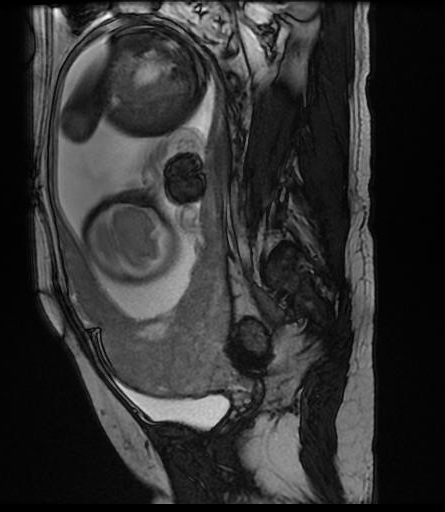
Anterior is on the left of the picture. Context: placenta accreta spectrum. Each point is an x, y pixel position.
Sagittal MRI of the gravid uterus, balanced steady-state free precession.
{"paraspinal muscle": "(330, 73), (314, 128) and (323, 189)", "amniotic fluid": "(85, 172)", "placenta": "(104, 316) and (128, 363)", "gluteal muscle": "(319, 443)"}